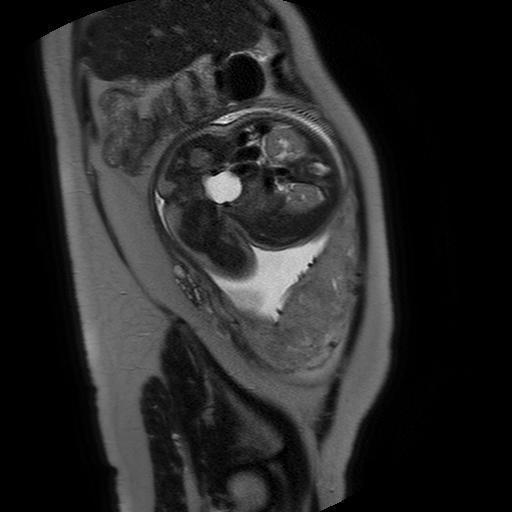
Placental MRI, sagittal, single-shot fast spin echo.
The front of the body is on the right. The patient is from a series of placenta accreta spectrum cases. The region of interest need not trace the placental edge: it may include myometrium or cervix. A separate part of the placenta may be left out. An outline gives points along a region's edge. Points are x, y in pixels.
Placenta accreta region of interest: outline 352,190 336,228 295,286 276,324 245,313 219,294 248,360 272,371 304,369 319,365 339,340 356,298 360,260 358,210.
- The region spans about 35% of the picture's height.
- It fills about 4% of the picture.